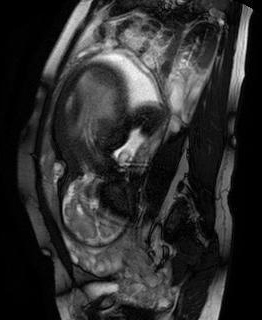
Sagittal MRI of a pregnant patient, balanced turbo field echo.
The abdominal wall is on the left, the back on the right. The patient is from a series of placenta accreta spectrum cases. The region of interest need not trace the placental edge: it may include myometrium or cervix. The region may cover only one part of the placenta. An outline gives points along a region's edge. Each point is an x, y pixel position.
Position of the placenta accreta region of interest: outline (43, 137) (46, 138) (52, 151) (52, 185) (57, 198) (60, 224) (77, 246) (90, 253) (102, 252) (121, 242) (129, 229) (136, 225) (135, 240) (131, 253) (123, 266) (114, 275) (105, 277) (92, 273) (77, 265) (71, 257) (44, 198) (41, 171) (41, 139).
From top to bottom the region covers roughly 45% of the picture.